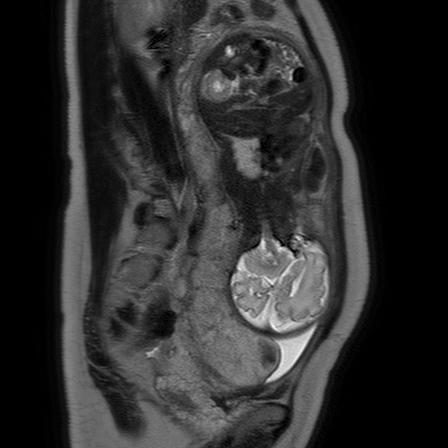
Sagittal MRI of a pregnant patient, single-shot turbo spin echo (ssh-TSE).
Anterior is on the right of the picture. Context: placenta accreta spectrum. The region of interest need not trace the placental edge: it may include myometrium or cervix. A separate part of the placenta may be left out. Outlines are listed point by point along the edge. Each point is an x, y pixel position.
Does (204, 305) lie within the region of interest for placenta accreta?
Yes.
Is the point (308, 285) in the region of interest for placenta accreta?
No, it is outside.
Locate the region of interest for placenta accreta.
Region of interest for placenta accreta: outline (187, 76) (181, 87) (178, 111) (202, 208) (202, 225) (181, 318) (198, 363) (212, 380) (255, 387) (276, 367) (278, 347) (273, 340) (248, 332) (232, 321) (223, 304) (221, 282) (231, 262) (237, 229) (230, 206) (218, 187) (216, 152) (197, 113).